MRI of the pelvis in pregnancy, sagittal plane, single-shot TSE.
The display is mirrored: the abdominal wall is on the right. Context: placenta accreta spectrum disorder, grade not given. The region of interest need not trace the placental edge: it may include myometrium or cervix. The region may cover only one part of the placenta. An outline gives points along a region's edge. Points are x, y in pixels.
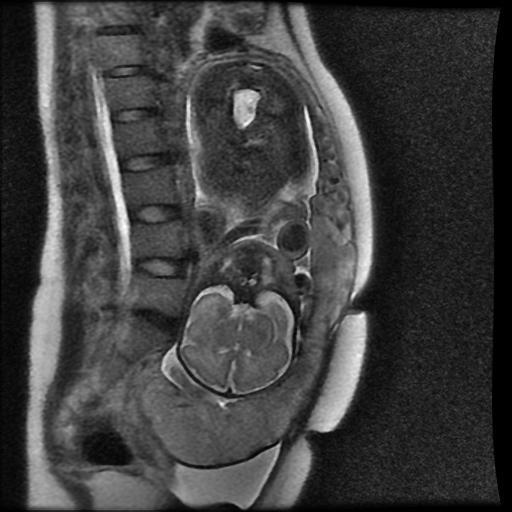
- The placental region of interest takes up about 7% of the picture's area.
- From top to bottom the region covers roughly 55% of the picture.
Placental region of interest: outline 315,197 313,315 293,374 255,400 223,407 173,391 159,356 147,357 131,384 124,430 135,454 157,469 167,469 171,458 196,466 245,459 270,446 297,416 353,287 353,245.